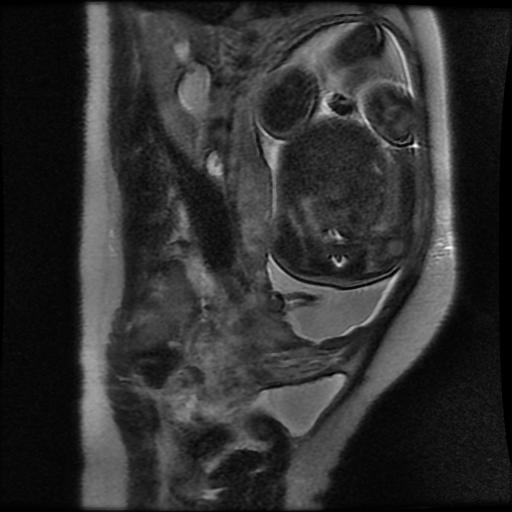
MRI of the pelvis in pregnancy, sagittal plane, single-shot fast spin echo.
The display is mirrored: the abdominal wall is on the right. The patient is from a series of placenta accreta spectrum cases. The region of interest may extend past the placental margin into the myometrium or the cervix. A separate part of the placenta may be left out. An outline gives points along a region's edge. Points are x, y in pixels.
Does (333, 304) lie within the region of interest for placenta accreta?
No, it is outside.
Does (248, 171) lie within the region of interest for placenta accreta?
Yes, it is inside.
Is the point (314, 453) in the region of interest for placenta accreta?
No, it lies outside the region.
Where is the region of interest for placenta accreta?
Region of interest for placenta accreta: outline (245, 104) (230, 106) (232, 221) (244, 269) (244, 354) (250, 372) (308, 375) (339, 362) (360, 333) (316, 344) (293, 335) (279, 323) (263, 255) (264, 166).